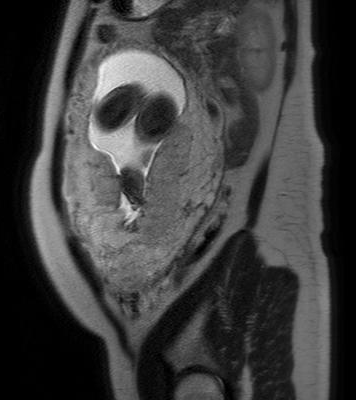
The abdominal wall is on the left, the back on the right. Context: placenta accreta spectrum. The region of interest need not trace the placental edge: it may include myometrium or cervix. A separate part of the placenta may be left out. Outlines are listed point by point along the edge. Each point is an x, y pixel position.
Sagittal MRI of a pregnant patient, single-shot TSE, slices from one side toward the other.
Image 1: placental region of interest, outline 185,123 222,127 223,172 201,220 162,278 121,294 101,277 65,208 62,172 70,147 76,139 109,157 128,231 146,209 149,172 158,150.
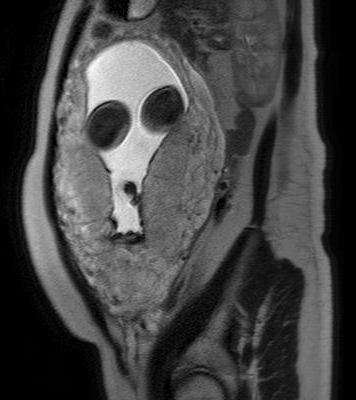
Image 2: region of interest, outline 211,105 226,150 205,220 163,305 139,315 113,315 92,296 58,228 51,184 56,152 66,142 77,142 95,153 109,185 109,234 130,247 140,245 145,236 143,190 155,153 197,107.
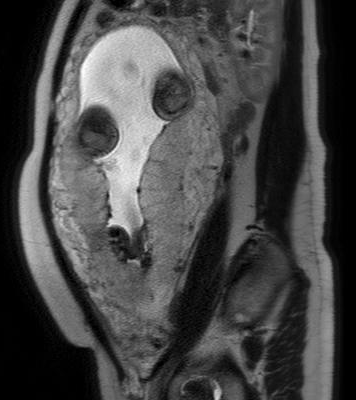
Image 3: region of interest, outline 210,110 215,114 223,170 165,316 167,346 147,359 124,349 102,323 61,247 47,201 47,164 55,142 69,132 104,179 106,214 100,235 114,256 145,271 152,245 139,200 150,151 177,117.
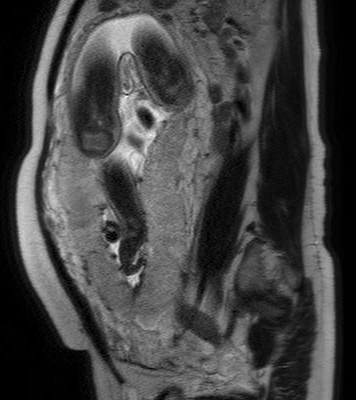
Image 4: region of interest, outline 201,107 211,109 211,165 188,251 177,351 160,366 114,357 44,224 42,181 50,146 65,123 92,173 99,226 118,276 130,293 136,292 147,257 142,170 166,124 186,109.
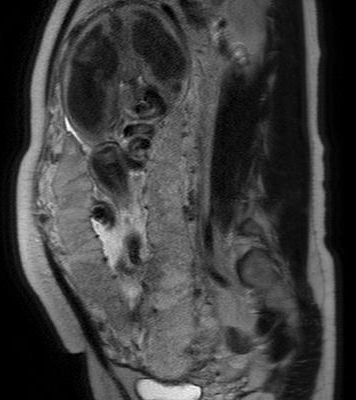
Image 5: region of interest, outline 189,105 202,155 199,255 215,332 205,364 175,384 110,360 42,229 37,172 54,142 65,132 74,138 91,187 94,239 115,291 137,319 151,246 144,180 161,134 176,112.
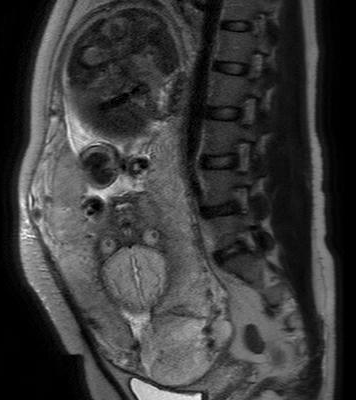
Image 6: region of interest, outline 185,119 202,250 224,289 232,332 211,373 193,383 170,385 137,378 105,359 44,248 28,199 39,156 56,136 65,141 80,171 79,206 99,285 139,348 174,280 166,221 151,183 151,156 166,124.
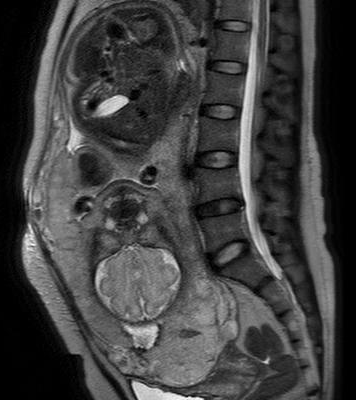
Image 7: region of interest, outline 192,112 182,165 185,194 209,270 233,294 238,318 235,352 262,370 248,386 224,393 186,392 119,372 82,321 36,224 36,174 58,146 71,157 72,217 91,295 133,347 152,351 182,292 185,274 181,240 159,178 157,149 165,129.
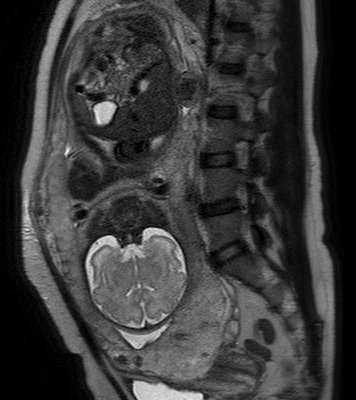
Image 8: region of interest, outline 195,111 197,131 189,156 188,214 205,262 234,286 239,329 232,345 253,356 260,365 252,393 215,393 189,384 130,373 111,364 64,288 36,227 34,206 39,178 54,148 61,152 63,203 77,238 89,300 101,319 128,348 149,346 183,311 196,281 196,271 172,207 167,175 168,160.
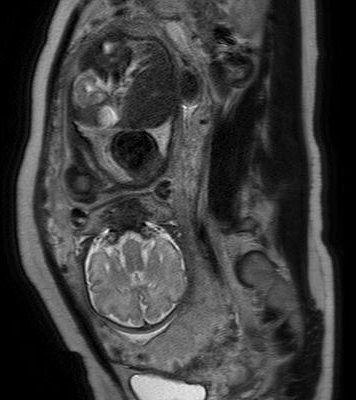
Image 9: region of interest, outline 194,124 206,133 194,205 196,230 212,280 231,312 236,332 220,356 190,372 138,371 109,357 51,255 40,209 40,189 53,166 65,196 83,298 99,322 131,346 141,348 168,330 186,306 197,281 194,259 179,214 174,156 174,146 181,132.